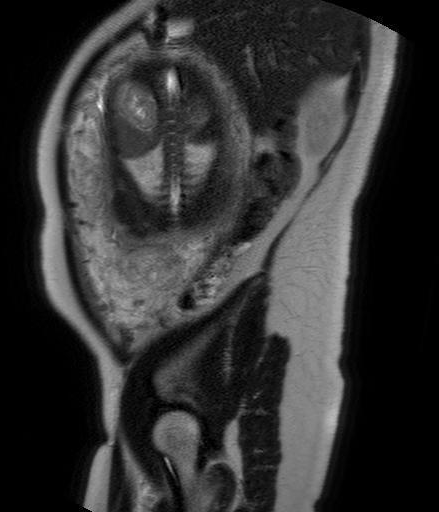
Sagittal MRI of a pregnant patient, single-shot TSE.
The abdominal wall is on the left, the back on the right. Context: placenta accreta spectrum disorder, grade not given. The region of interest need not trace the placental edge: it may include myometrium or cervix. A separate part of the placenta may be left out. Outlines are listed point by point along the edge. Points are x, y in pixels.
- The placenta accreta region of interest fills about 6% of the picture.
- It spans about 40% of the picture's height.
Placenta accreta region of interest: outline (86, 107) (98, 111) (109, 218) (119, 236) (132, 247) (207, 243) (176, 299) (140, 322) (119, 324) (95, 314) (79, 260) (62, 152) (67, 126).